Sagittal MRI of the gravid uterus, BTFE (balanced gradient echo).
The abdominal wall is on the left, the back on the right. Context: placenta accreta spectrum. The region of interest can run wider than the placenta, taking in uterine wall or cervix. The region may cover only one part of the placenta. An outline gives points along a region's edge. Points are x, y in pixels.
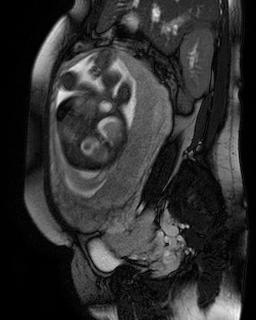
Position of the region of interest for placenta accreta: outline (122, 51) (149, 63) (170, 88) (172, 101) (171, 131) (150, 168) (138, 208) (153, 213) (153, 239) (144, 253) (133, 257) (114, 253) (103, 242) (101, 231) (87, 233) (73, 225) (60, 211) (51, 187) (51, 147) (61, 181) (87, 200) (108, 180) (124, 153) (136, 118) (139, 84).
From top to bottom the region covers roughly 65% of the picture. It takes up about 11% of the picture's area.